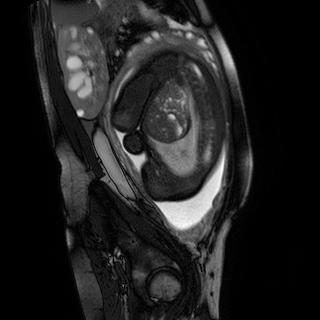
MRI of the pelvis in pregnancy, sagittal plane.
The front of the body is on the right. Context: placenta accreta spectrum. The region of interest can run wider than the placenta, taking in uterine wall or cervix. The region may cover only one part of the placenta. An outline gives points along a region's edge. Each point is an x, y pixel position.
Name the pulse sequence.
Balanced SSFP.
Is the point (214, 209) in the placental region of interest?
Yes, it lies within the region.
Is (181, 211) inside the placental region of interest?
No.
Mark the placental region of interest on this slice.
Placental region of interest: outline 226,163 226,167 223,173 222,187 216,195 213,205 199,225 189,230 177,231 166,222 171,231 178,235 182,241 187,243 197,240 212,222 223,198 226,176.